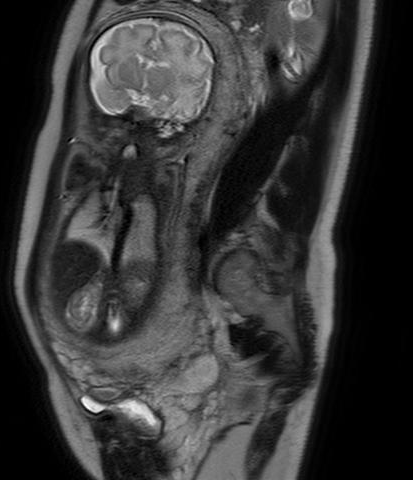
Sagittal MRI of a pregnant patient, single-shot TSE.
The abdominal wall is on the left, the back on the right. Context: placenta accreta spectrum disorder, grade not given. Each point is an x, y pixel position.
Fetal brain: (148, 81).
Paraspinal muscle: (314, 129).
Iliopsoas muscle: (254, 161) and (233, 205).
Fetal limb: (72, 328).
Myometrium: (150, 359).
Gluteal muscle: (295, 378).